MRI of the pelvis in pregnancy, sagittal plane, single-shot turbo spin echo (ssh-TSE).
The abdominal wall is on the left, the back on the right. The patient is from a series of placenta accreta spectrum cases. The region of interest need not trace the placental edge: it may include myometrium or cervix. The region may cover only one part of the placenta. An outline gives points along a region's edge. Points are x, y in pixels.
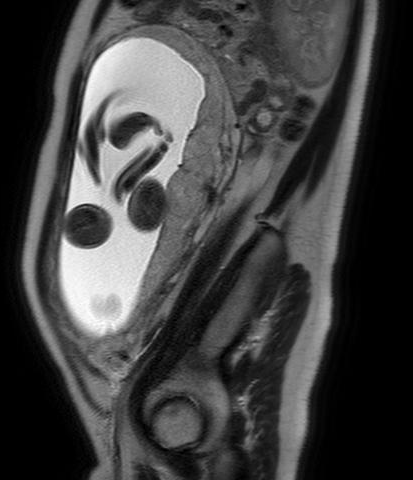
The placental region of interest fills about 6% of the picture.
Placental region of interest: outline 160,23 191,30 216,60 241,134 236,166 195,254 177,281 143,311 142,279 164,235 169,188 207,98 204,76 194,63 168,42 135,31.